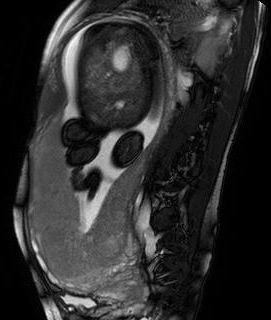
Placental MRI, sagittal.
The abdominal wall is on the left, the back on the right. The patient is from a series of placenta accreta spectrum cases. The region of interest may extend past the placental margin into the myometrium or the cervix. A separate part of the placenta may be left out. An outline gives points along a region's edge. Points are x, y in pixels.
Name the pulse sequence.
Balanced turbo field echo.
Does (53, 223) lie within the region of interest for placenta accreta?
Yes.
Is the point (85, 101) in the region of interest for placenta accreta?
No, it lies outside the region.
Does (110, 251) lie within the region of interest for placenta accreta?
Yes, it lies within the region.
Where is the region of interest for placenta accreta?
Region of interest for placenta accreta: outline 61,109 58,136 64,171 77,227 85,235 122,174 150,147 133,205 147,282 146,297 140,304 109,305 92,296 67,293 49,280 35,255 28,224 33,170 30,154.